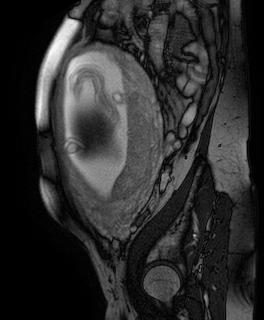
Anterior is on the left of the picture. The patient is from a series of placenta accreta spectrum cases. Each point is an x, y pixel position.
Sagittal MRI of the gravid uterus, BTFE (balanced gradient echo).
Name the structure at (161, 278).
Femoral head.
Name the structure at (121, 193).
Placenta.
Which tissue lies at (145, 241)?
Iliopsoas muscle.
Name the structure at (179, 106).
Maternal bowel.
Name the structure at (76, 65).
Amniotic fluid.